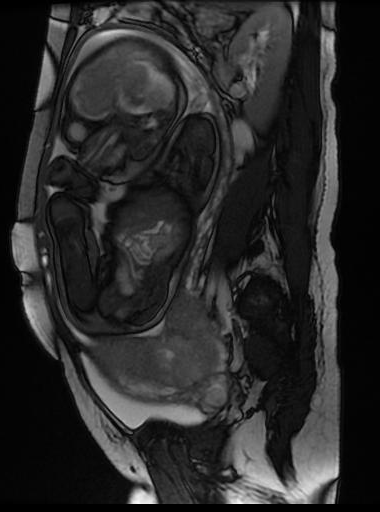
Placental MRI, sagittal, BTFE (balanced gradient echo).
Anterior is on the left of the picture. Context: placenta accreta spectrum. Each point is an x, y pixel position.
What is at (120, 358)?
Placenta.
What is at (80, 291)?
Fetal limb.
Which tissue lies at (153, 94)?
Fetal brain.
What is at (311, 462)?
Subcutaneous fat.
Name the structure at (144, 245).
Fetal trunk.